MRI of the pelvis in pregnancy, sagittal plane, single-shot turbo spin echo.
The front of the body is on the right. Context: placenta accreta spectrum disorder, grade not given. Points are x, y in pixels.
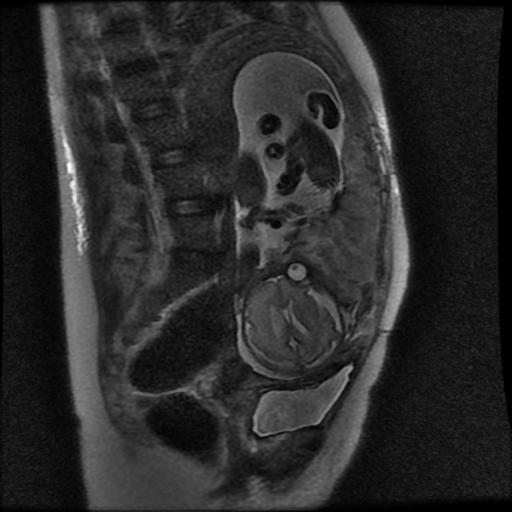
Amniotic fluid: (286, 85).
Fetal brain: (263, 318) and (320, 339).
Rectum or sigmoid colon: (199, 331).
Cervix: (235, 377).
Pubic bone: (298, 457).